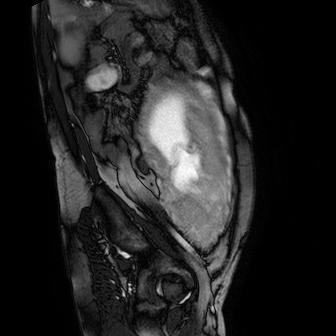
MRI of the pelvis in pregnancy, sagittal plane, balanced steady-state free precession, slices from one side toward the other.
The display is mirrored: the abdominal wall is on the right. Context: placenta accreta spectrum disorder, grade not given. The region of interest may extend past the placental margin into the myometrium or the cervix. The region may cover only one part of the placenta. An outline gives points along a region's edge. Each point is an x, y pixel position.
Image 1: placenta accreta region of interest, outline 191,103 187,103 190,126 200,151 199,177 195,187 179,196 169,179 166,156 155,146 146,145 158,174 159,191 165,210 190,241 207,252 215,246 228,221 233,197 233,164 224,118 215,109.
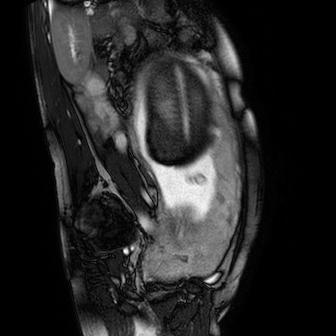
Image 2: region of interest, outline 217,82 213,113 224,128 216,143 220,172 217,192 212,209 199,223 178,221 165,209 158,214 140,264 145,277 162,283 208,276 223,261 236,228 242,190 238,144.
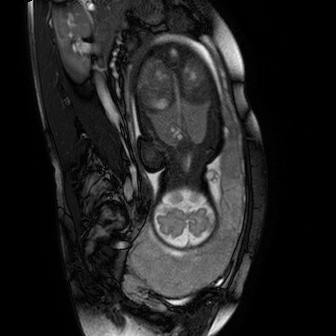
Image 3: region of interest, outline 225,108 229,133 221,169 223,200 214,235 201,248 176,257 159,244 145,223 127,265 126,283 134,295 147,295 150,289 169,299 182,298 210,284 228,267 243,233 245,165 241,136.
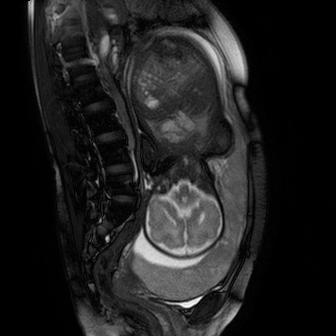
Image 4: region of interest, outline 233,110 238,134 222,175 221,197 225,224 213,251 208,257 179,271 154,264 135,252 129,243 115,270 117,288 169,302 186,302 212,290 228,276 236,262 245,230 249,165 246,138.
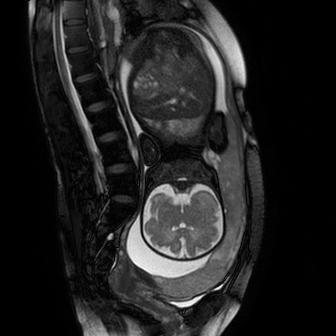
Image 5: region of interest, outline 231,88 227,148 223,160 223,186 228,215 225,239 203,265 171,279 139,274 123,258 113,273 113,286 118,293 129,298 156,296 164,300 189,299 214,288 233,265 244,236 246,201 240,125.
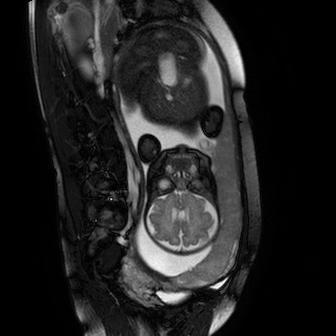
Image 6: region of interest, outline 229,105 215,150 220,223 214,245 198,262 177,276 147,275 153,289 158,292 179,292 203,285 217,280 229,270 241,218 236,125.
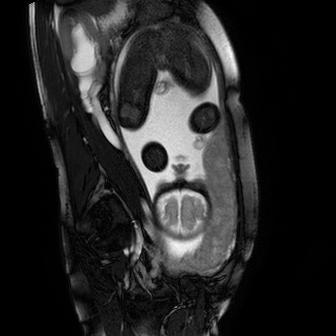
Image 7: region of interest, outline 225,114 212,135 205,161 209,175 213,212 196,251 185,259 164,260 174,272 215,273 228,260 234,249 234,174 230,135.
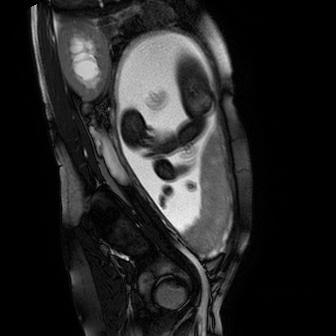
Image 8: region of interest, outline 220,124 203,155 202,208 191,228 183,235 192,251 203,259 224,249 235,207 227,143.
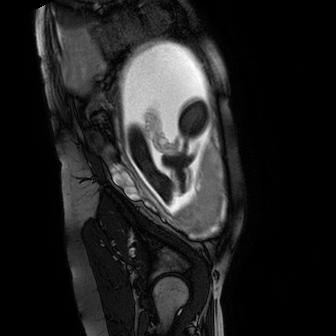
Image 9: region of interest, outline 216,130 212,132 193,198 172,215 164,216 166,222 193,238 211,237 226,216 227,194.